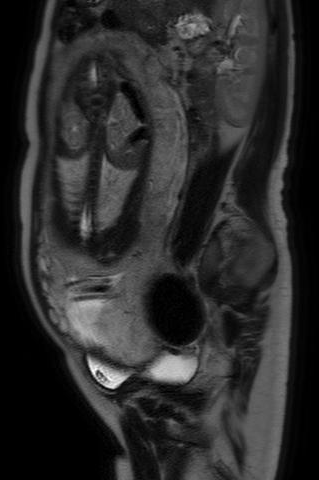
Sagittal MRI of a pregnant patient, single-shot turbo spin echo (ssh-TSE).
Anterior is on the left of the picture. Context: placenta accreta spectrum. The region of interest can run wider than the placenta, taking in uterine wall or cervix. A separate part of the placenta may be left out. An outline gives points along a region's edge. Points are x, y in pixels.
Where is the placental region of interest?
Placental region of interest: outline (138, 45) (153, 55) (170, 82) (181, 107) (183, 137) (179, 202) (156, 271) (139, 296) (153, 342) (147, 366) (115, 362) (92, 346) (92, 324) (150, 236) (149, 194) (160, 145).